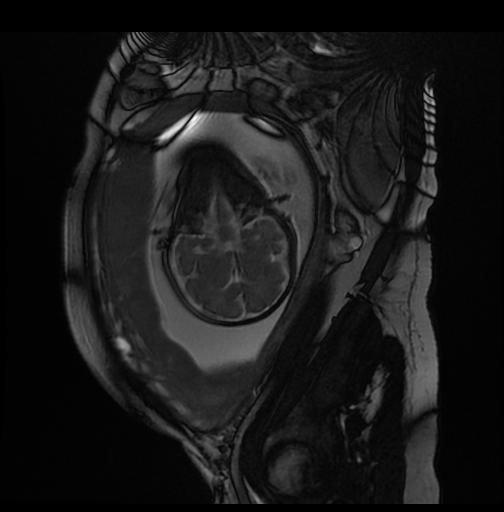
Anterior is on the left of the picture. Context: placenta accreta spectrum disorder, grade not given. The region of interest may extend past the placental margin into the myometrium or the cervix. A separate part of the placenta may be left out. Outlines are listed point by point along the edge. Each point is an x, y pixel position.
MRI of the pelvis in pregnancy, sagittal plane, balanced steady-state free precession.
The placental region of interest spans about 55% of the picture's height. It takes up about 6% of the picture's area.
Placental region of interest: outline 148,150 145,278 158,330 195,371 244,364 263,369 235,417 214,433 193,429 147,390 128,368 102,307 92,246 94,189 105,163.